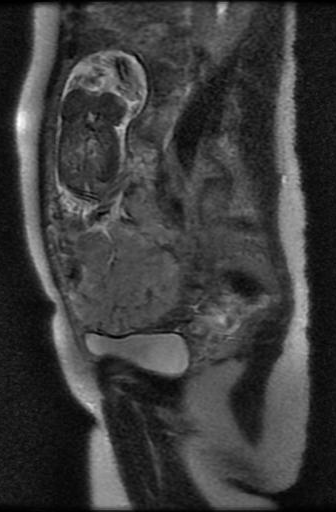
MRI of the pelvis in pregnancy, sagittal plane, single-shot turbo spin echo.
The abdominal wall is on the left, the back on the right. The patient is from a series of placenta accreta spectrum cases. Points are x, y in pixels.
Position of the paraspinal muscle: (255, 101).
Position of the iliopsoas muscle: (201, 120).
Position of the maternal bowel: (142, 161).
Position of the placenta: (73, 275).
Position of the subcutaneous fat: (282, 400) and (275, 453).
Position of the hip or thigh muscle: (137, 464).